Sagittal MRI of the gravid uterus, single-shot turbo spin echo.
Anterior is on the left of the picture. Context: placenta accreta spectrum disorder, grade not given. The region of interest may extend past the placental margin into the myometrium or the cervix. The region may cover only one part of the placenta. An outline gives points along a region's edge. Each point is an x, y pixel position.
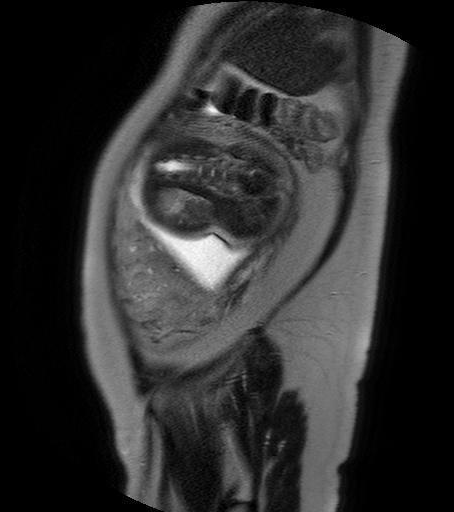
Position of the placenta accreta region of interest: outline 124,189 142,228 191,284 210,293 233,289 202,337 170,350 149,347 119,307 111,238.
The region spans about 30% of the picture's height. It is at most about 45% as thick as it is long.